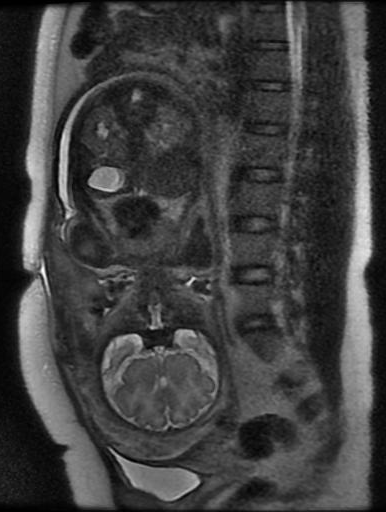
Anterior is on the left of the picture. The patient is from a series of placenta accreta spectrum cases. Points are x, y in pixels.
Placental MRI, sagittal, single-shot fast spin echo.
{"maternal vertebral body": "(259, 155) and (246, 248)", "fetal trunk": "(135, 215)", "fetal brain": "(143, 374)", "placenta": "(89, 376)", "maternal bladder": "(183, 481)"}